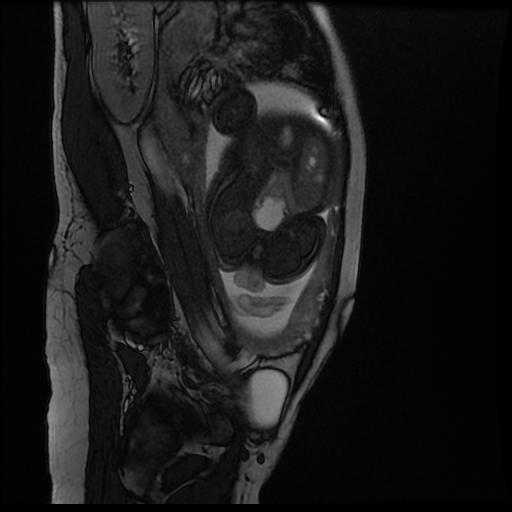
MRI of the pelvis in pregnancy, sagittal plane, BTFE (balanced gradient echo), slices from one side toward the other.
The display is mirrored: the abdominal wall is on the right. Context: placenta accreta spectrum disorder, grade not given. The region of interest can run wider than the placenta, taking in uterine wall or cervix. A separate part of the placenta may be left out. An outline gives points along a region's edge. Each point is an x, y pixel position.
Image 1: region of interest for placenta accreta, outline 336,160 331,212 320,257 288,321 277,338 258,338 236,325 230,316 243,343 264,351 293,343 314,314 330,262 342,194.
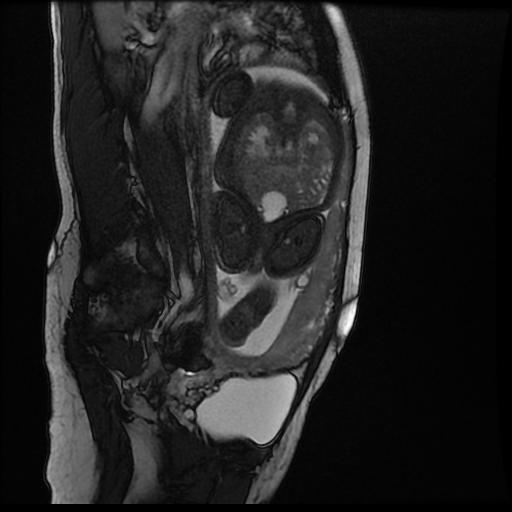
Image 2: region of interest, outline 341,117 343,147 338,189 328,231 306,289 269,351 263,355 242,356 222,346 214,315 204,350 221,370 245,378 291,370 311,354 321,333 337,271 351,162 348,124.
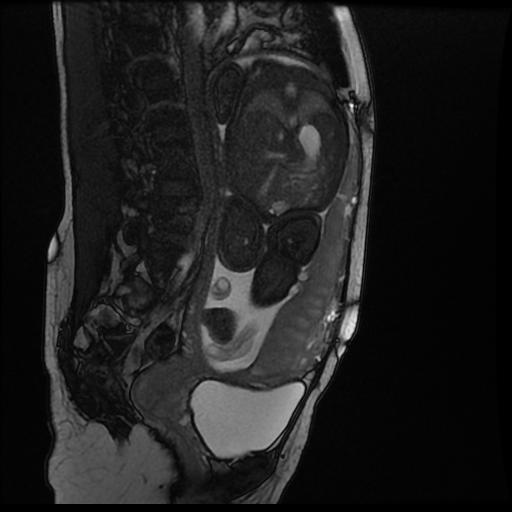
Image 3: region of interest, outline 353,122 342,189 326,217 317,258 281,310 256,360 234,373 211,371 189,356 152,366 130,387 133,401 149,421 176,417 200,379 262,390 290,383 325,355 335,331 352,211 362,176.
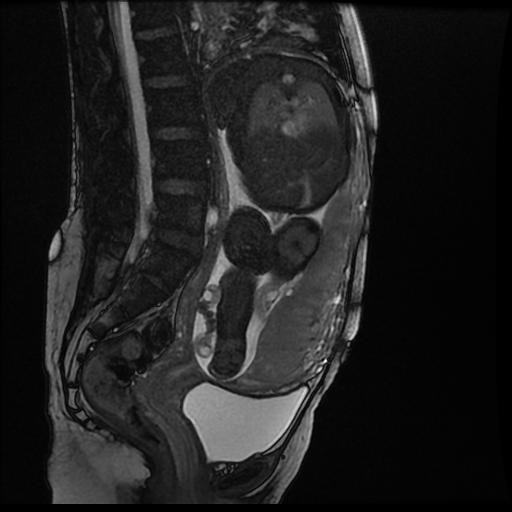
Image 4: region of interest, outline 360,140 347,187 327,211 306,270 268,315 240,376 223,384 208,381 195,366 187,339 141,373 131,387 138,397 157,411 175,415 188,391 205,382 253,398 270,398 286,394 316,375 337,339 351,258 364,221 368,169.
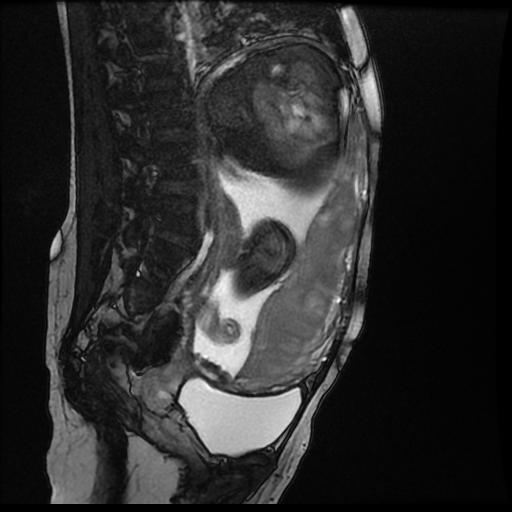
Image 5: region of interest, outline 352,113 337,185 251,339 244,370 233,381 196,374 205,383 254,396 288,388 317,369 338,325 359,245 365,178.
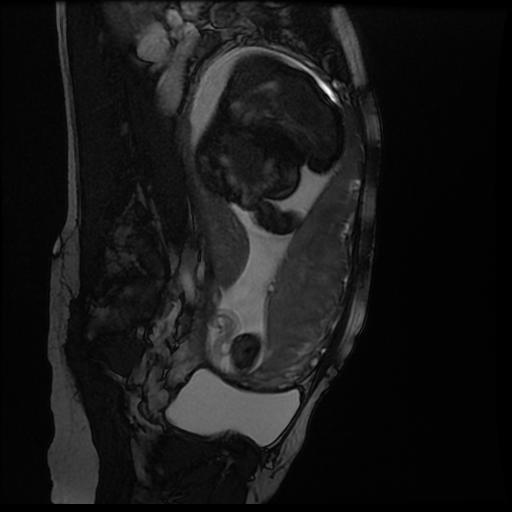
Image 6: region of interest, outline 348,111 347,150 299,224 276,270 266,313 263,362 248,375 225,374 212,367 247,391 293,386 322,360 333,333 346,289 363,174.
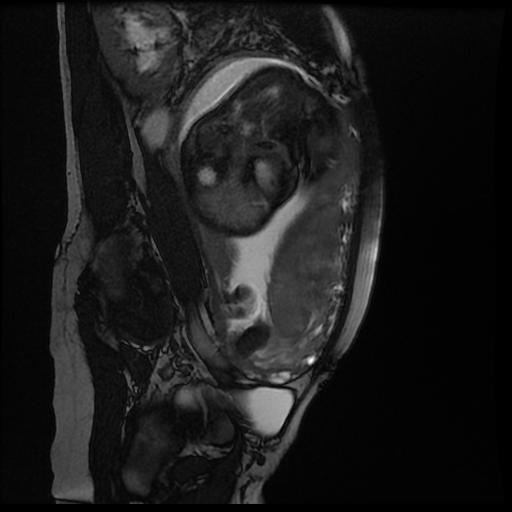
Image 7: region of interest, outline 344,115 335,170 285,231 274,262 268,283 276,327 246,358 227,330 240,369 269,383 308,369 337,319 358,166 358,135.
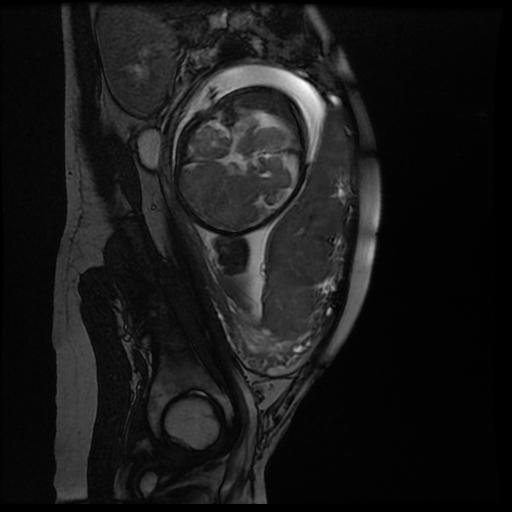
Image 8: region of interest, outline 329,102 308,177 276,226 265,253 260,321 247,319 226,290 214,287 210,291 246,365 270,375 285,375 303,365 322,338 337,297 351,172 348,129 343,115.
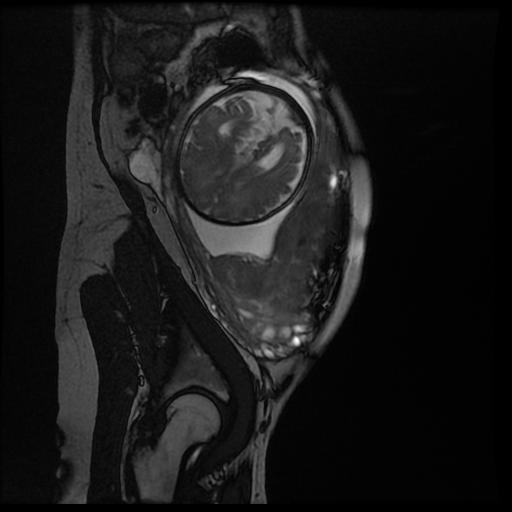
Image 9: region of interest, outline 318,100 307,186 270,261 212,257 196,266 207,309 261,360 298,351 312,331 311,286 331,241 341,184 335,120.